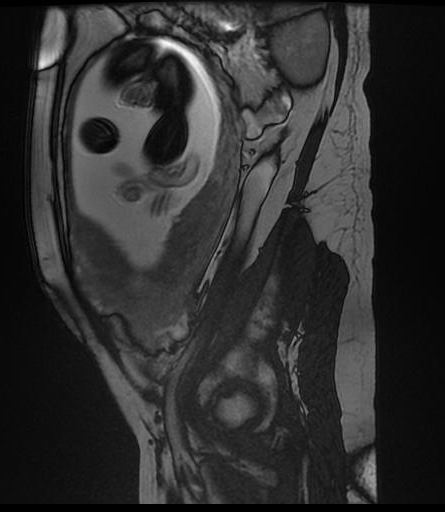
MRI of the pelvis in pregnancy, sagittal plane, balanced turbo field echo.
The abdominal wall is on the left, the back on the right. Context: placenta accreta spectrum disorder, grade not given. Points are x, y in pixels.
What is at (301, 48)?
Maternal kidney.
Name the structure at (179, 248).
Placenta.
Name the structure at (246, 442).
Hip bone.
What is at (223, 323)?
Iliopsoas muscle.
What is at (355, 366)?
Subcutaneous fat.